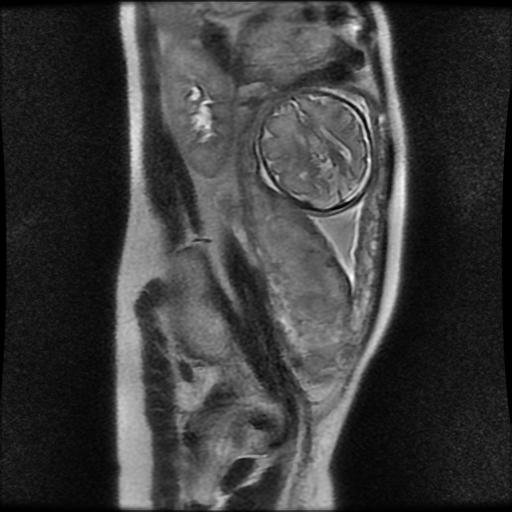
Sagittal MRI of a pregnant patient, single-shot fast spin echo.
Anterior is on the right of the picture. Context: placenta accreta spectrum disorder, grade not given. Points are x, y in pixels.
{"maternal bowel": "(346, 59)", "maternal kidney": "(178, 117)", "fetal brain": "(355, 143) and (300, 187)", "placenta": "(316, 257)", "subcutaneous fat": "(137, 447)"}